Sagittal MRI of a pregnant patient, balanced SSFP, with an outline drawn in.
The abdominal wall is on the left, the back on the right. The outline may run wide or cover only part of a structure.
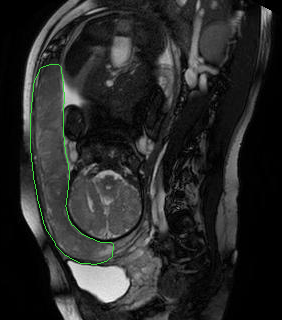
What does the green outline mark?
The region of interest for placenta accreta. It is at most about 15% as thick as it is long.